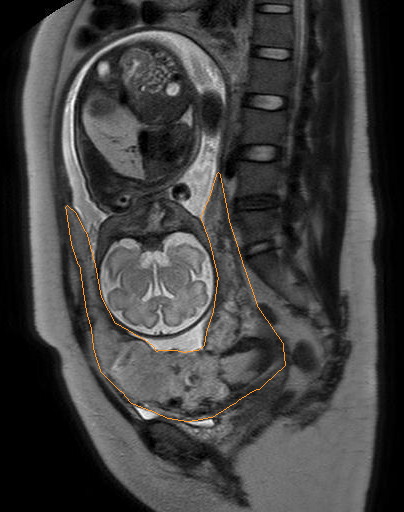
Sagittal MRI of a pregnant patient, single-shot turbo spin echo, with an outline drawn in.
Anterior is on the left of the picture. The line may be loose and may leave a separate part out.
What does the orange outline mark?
The placenta accreta region of interest. From top to bottom the region covers roughly 50% of the picture. It fills about 9% of the picture.